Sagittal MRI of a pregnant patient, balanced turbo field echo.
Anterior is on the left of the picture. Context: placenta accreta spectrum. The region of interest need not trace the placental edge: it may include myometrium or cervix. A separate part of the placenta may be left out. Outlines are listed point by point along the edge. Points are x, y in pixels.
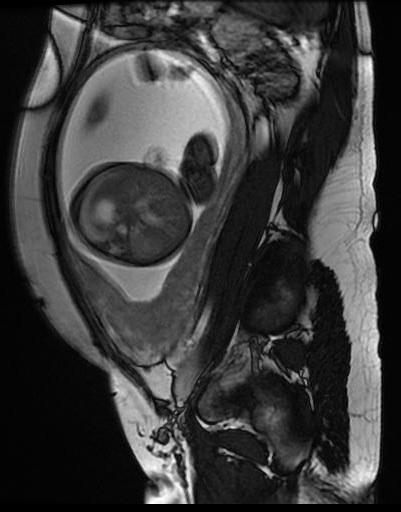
Position of the region of interest for placenta accreta: outline 235,99 247,116 245,165 221,236 210,246 206,282 189,337 157,364 134,363 122,353 84,291 70,244 127,297 151,299 188,245 203,211 213,203 219,178 230,162.
- The region spans about 50% of the picture's height.